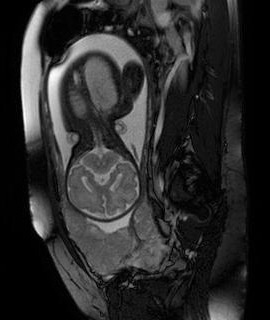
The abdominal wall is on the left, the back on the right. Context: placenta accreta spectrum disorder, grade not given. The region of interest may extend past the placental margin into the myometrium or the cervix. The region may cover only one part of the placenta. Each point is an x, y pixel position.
Placental MRI, sagittal, balanced SSFP.
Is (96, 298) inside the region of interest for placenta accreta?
No.
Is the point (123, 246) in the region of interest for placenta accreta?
Yes, it lies within the region.
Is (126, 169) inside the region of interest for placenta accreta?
No, it lies outside the region.